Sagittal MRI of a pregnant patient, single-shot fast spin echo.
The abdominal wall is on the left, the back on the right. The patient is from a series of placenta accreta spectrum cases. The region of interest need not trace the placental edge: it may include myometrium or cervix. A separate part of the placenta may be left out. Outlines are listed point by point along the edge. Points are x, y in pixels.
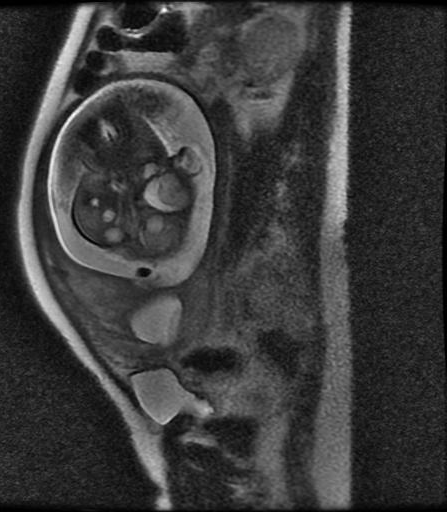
Measurements: The region of interest for placenta accreta fills about 4% of the picture.
Position of the region of interest for placenta accreta: outline (47, 214) (50, 221) (52, 217) (57, 241) (75, 264) (131, 280) (138, 289) (148, 291) (129, 318) (130, 328) (144, 342) (158, 346) (176, 344) (185, 315) (181, 298) (174, 292) (192, 274) (210, 239) (215, 304) (207, 326) (176, 362) (149, 369) (127, 366) (102, 349) (69, 314) (45, 264).